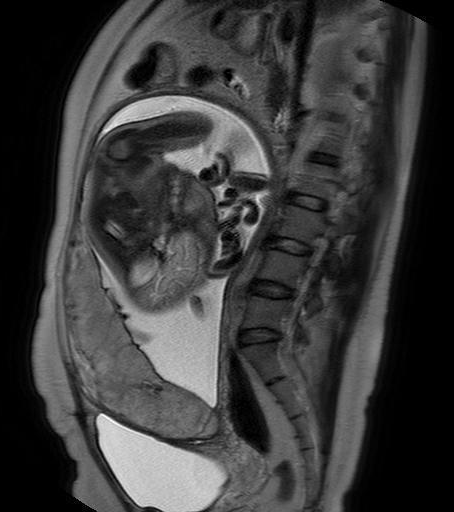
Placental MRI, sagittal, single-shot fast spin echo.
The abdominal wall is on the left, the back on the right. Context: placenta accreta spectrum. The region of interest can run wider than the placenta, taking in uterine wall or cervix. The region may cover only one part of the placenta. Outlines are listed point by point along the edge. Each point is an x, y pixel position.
Position of the placenta accreta region of interest: outline 76,223 131,342 158,376 212,409 221,426 212,437 153,434 113,418 90,399 75,374 63,305 68,240.
The region is at most about 25% as thick as it is long. It takes up about 5% of the picture's area.